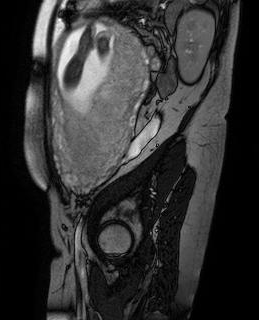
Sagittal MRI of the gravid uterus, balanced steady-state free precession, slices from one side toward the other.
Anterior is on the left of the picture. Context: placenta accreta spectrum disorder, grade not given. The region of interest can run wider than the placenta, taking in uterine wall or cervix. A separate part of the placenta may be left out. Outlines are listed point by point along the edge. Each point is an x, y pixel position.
Image 1: region of interest for placenta accreta, outline (118, 23) (142, 40) (148, 64) (147, 90) (119, 165) (99, 187) (88, 194) (75, 194) (57, 173) (51, 147) (53, 75) (66, 107) (86, 112) (107, 77).
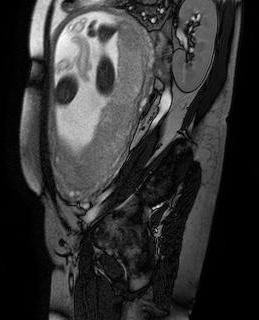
Image 2: region of interest, outline (117, 8) (135, 17) (144, 28) (153, 48) (154, 78) (124, 162) (104, 191) (85, 208) (57, 192) (48, 129) (77, 159) (92, 141) (100, 110) (113, 97) (118, 82).
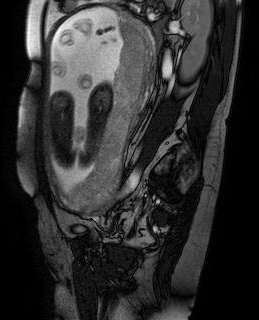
Image 3: region of interest, outline (125, 14) (136, 17) (147, 25) (153, 38) (154, 79) (145, 110) (125, 153) (122, 179) (114, 202) (105, 215) (94, 216) (66, 209) (59, 202) (63, 197) (69, 196) (73, 188) (86, 181) (97, 164) (115, 101) (115, 81) (125, 46) (122, 28) (122, 16).
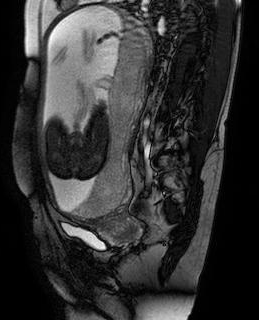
Image 4: region of interest, outline (123, 10) (149, 30) (154, 59) (147, 99) (129, 149) (133, 191) (128, 212) (142, 220) (144, 231) (137, 243) (116, 246) (65, 216) (89, 197) (111, 157) (110, 86) (119, 63).
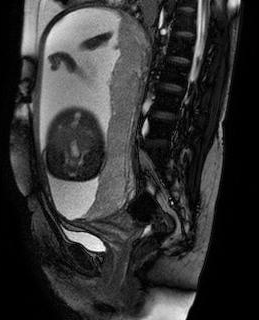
Image 5: region of interest, outline (124, 11) (143, 27) (149, 44) (149, 73) (133, 154) (134, 193) (127, 207) (128, 215) (142, 229) (132, 241) (112, 240) (76, 224) (95, 205) (106, 169) (107, 137) (113, 119) (111, 80) (121, 54) (119, 29).
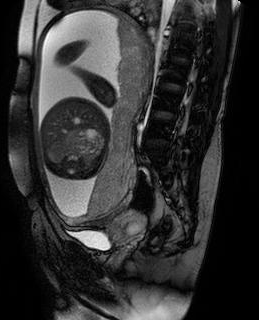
Image 6: region of interest, outline (122, 12) (138, 24) (151, 43) (153, 69) (144, 107) (136, 120) (135, 174) (125, 205) (146, 217) (145, 227) (116, 239) (108, 230) (82, 224) (112, 150) (114, 113) (122, 95).
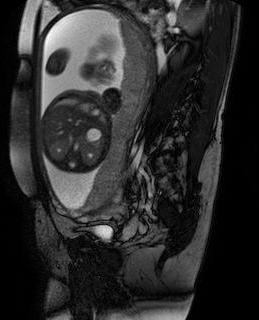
Image 7: region of interest, outline (124, 13) (132, 17) (150, 40) (156, 79) (125, 157) (121, 182) (115, 193) (106, 207) (76, 216) (68, 210) (82, 208) (93, 189) (94, 179) (108, 157) (114, 135) (114, 119) (123, 104) (124, 58) (127, 52) (122, 31).
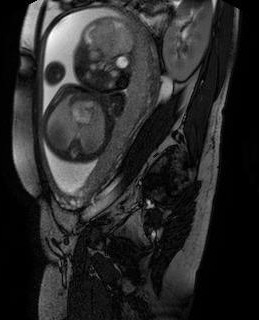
Image 8: region of interest, outline (134, 16) (145, 27) (156, 52) (158, 86) (153, 103) (148, 116) (133, 136) (113, 180) (90, 204) (82, 209) (72, 209) (72, 203) (108, 149) (134, 80).
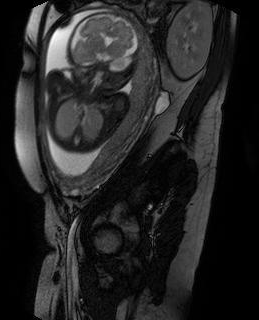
Image 9: region of interest, outline (142, 25) (156, 57) (159, 78) (147, 123) (125, 158) (99, 188) (83, 199) (69, 199) (61, 195) (56, 187) (51, 167) (65, 178) (77, 178) (87, 173) (127, 116) (133, 102) (131, 94) (140, 60).
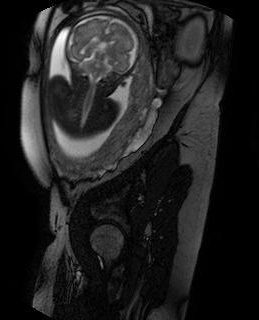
Image 10: region of interest, outline (145, 37) (152, 77) (144, 123) (125, 146) (114, 169) (105, 170) (99, 177) (79, 182) (74, 188) (57, 170) (52, 157) (50, 137) (62, 154) (70, 158) (89, 158) (102, 147) (128, 110) (130, 90).
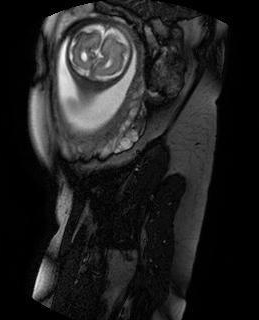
Image 11: region of interest, outline (142, 57) (144, 86) (142, 102) (134, 122) (121, 135) (112, 154) (107, 159) (96, 156) (86, 161) (80, 157) (77, 160) (69, 161) (58, 147) (55, 105) (61, 118) (69, 124) (70, 129) (82, 133) (98, 130) (117, 112).